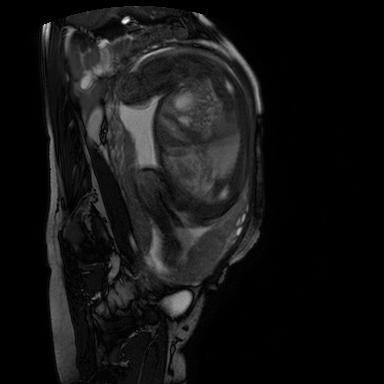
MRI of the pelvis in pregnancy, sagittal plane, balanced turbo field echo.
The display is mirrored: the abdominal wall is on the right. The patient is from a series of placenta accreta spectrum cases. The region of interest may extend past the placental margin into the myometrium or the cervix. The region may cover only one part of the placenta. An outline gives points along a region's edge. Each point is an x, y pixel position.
The placental region of interest takes up about 4% of the picture's area.
Position of the placental region of interest: outline 111,111 106,123 107,147 126,200 136,246 146,268 154,279 191,286 211,271 234,242 245,219 245,197 243,193 233,209 199,239 175,269 157,274 149,260 149,225 136,205 132,191 132,143.